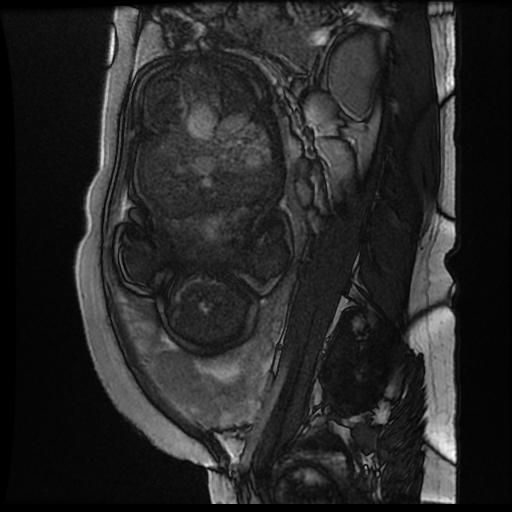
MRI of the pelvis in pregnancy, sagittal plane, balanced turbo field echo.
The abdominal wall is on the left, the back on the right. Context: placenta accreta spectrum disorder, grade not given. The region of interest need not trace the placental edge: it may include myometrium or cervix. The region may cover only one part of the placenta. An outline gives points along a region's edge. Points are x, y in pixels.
- The placental region of interest takes up about 4% of the picture's area.
- It spans about 30% of the picture's height.
Position of the placental region of interest: outline (295, 276) (274, 343) (262, 404) (247, 420) (228, 427) (203, 426) (184, 416) (151, 380) (125, 332) (114, 294) (122, 291) (151, 303) (160, 343) (201, 374) (227, 380) (259, 327) (277, 284).